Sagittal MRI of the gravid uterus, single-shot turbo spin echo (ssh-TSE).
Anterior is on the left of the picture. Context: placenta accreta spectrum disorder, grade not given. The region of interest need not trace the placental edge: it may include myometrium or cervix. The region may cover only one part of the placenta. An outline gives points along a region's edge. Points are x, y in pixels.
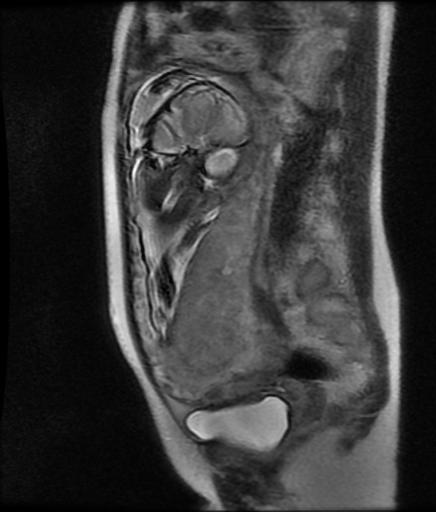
Position of the region of interest for placenta accreta: outline (264, 179) (250, 297) (280, 342) (282, 365) (261, 391) (237, 401) (201, 405) (178, 399) (164, 386) (163, 354) (194, 254) (221, 212).
From top to bottom the region covers roughly 45% of the picture. At its thickest the region measures about 45% of its long extent.